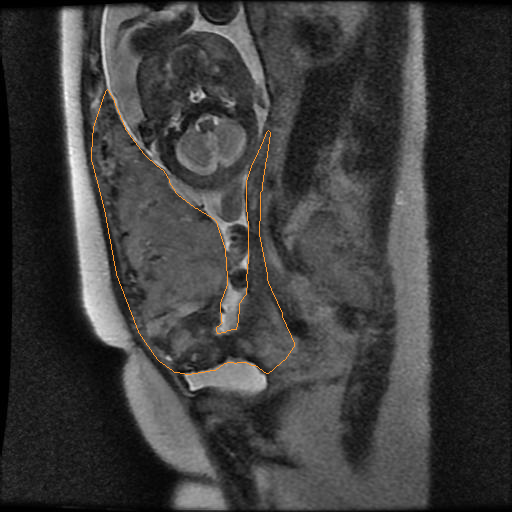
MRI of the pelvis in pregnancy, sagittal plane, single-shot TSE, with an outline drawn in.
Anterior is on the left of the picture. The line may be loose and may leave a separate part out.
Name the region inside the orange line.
The placental region of interest. It takes up about 10% of the picture's area.